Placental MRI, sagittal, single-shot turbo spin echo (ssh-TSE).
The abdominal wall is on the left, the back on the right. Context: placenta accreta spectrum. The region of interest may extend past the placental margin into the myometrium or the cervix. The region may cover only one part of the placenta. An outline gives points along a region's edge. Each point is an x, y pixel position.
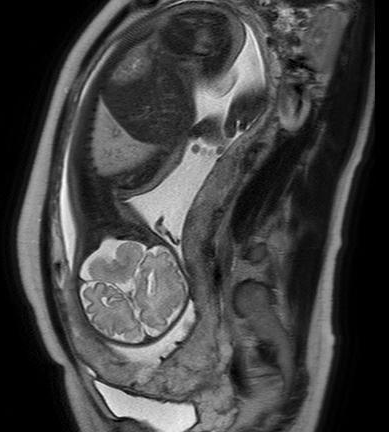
The region of interest for placenta accreta takes up about 8% of the picture's area.
Position of the region of interest for placenta accreta: outline 250,129 256,143 247,172 219,211 213,228 212,274 222,302 228,347 226,379 230,415 207,420 189,401 152,398 97,378 76,353 58,305 58,289 67,260 72,301 89,331 108,350 127,361 161,364 178,352 192,334 198,317 184,244 187,216 200,186 235,141.